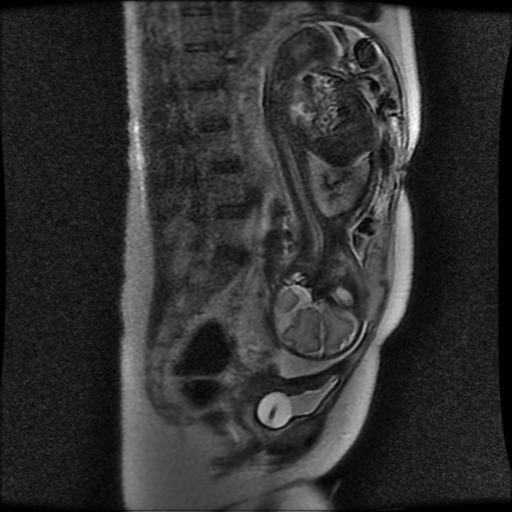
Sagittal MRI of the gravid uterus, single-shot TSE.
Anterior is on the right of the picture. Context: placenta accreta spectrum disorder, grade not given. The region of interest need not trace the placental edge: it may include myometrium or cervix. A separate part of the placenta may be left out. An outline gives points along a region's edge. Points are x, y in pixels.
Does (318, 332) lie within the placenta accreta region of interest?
No.
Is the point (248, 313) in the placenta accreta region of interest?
Yes, it lies within the region.
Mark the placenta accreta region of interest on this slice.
Placenta accreta region of interest: outline 257,61 240,84 237,115 248,170 261,192 263,206 252,233 246,270 236,294 233,322 238,357 220,393 221,406 229,410 249,405 276,372 262,317 262,238 273,192 276,160 257,110.